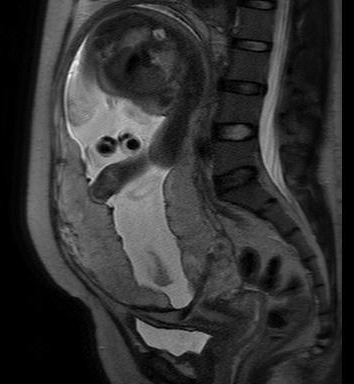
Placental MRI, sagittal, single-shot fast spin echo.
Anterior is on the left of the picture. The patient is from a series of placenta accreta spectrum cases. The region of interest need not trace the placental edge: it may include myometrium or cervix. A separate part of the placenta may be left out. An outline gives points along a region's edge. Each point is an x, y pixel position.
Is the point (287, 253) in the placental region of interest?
No.
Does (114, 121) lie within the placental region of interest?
No.
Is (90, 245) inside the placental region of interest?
Yes, it lies within the region.
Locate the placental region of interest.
Placental region of interest: outline 66,133 79,150 87,195 106,207 136,287 162,294 171,308 190,303 194,287 169,224 165,179 194,150 210,205 233,247 239,287 258,291 261,297 264,314 255,331 235,335 152,320 116,301 77,267 57,224 54,198 55,162.